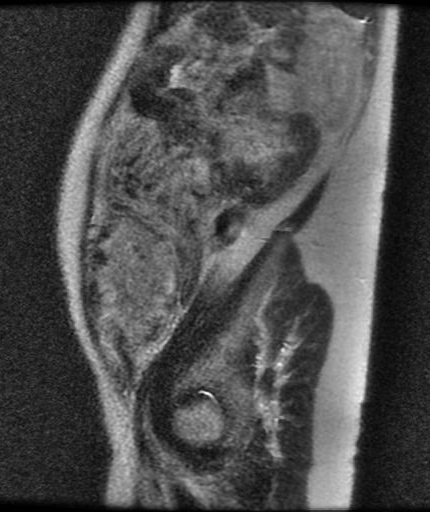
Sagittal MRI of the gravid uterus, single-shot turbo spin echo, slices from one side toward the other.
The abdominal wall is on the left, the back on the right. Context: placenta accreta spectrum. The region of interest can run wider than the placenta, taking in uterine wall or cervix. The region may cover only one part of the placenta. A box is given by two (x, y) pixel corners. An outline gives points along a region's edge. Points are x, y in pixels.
Image 1: placental region of interest, box (92, 190)-(180, 349).
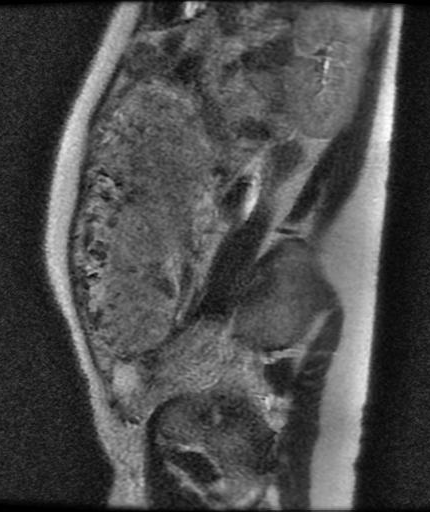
Image 2: region of interest, box (77, 78)-(213, 356).
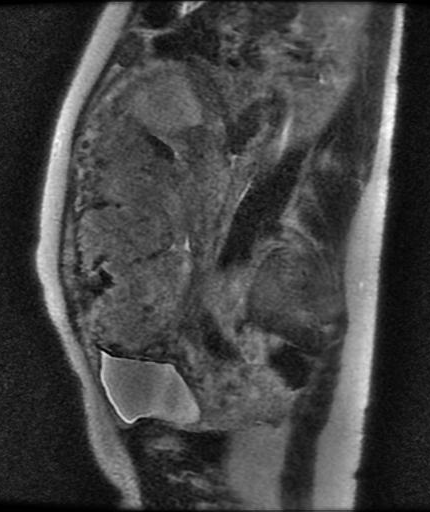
Image 3: region of interest, box (73, 107)-(192, 362).
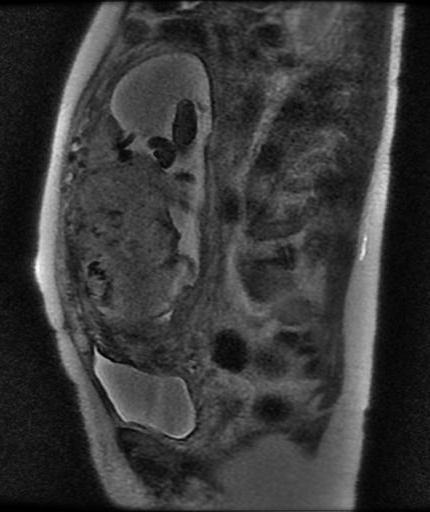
Image 4: region of interest, box (63, 157)-(193, 364).
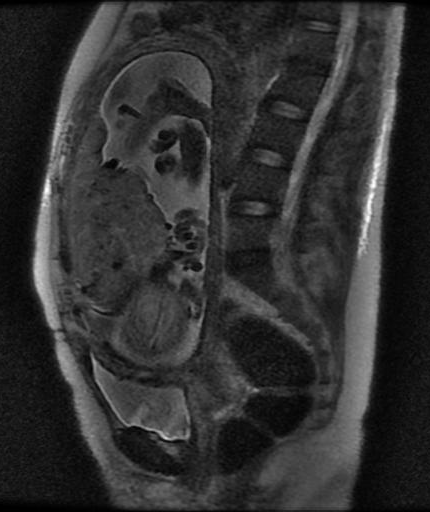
Image 5: region of interest, box (58, 165)-(172, 314).
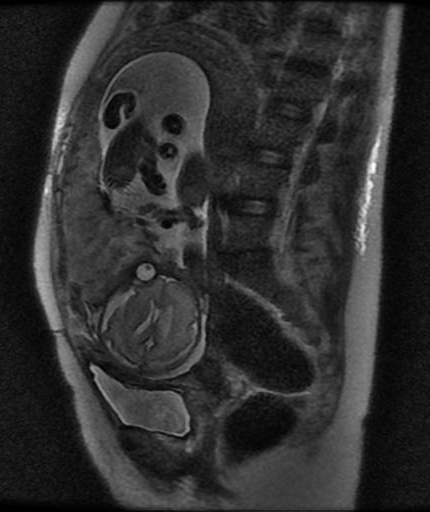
Image 6: region of interest, outline (65, 182) (89, 188) (100, 195) (109, 213) (144, 223) (146, 228) (147, 248) (136, 254) (112, 280) (104, 286) (88, 307) (77, 297) (75, 298) (84, 309) (90, 332) (101, 348) (118, 368) (150, 383) (178, 379) (193, 372) (204, 357) (217, 365) (225, 379) (225, 393) (220, 397) (184, 386) (161, 385) (136, 381) (108, 369) (86, 352) (72, 316) (65, 291) (64, 272) (59, 263) (57, 252) (55, 212).
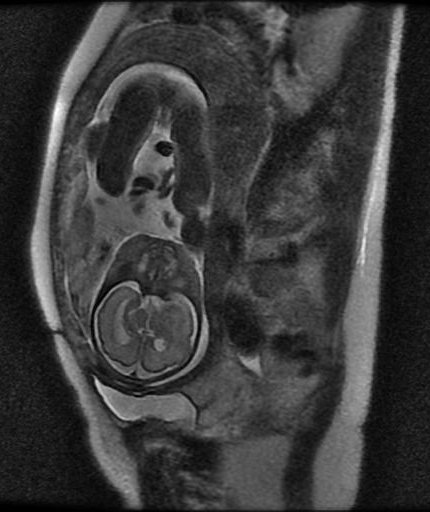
Image 7: region of interest, outline (72, 184) (80, 188) (90, 220) (109, 247) (88, 301) (82, 334) (68, 309) (55, 247) (56, 210).
The region is largest on image 2.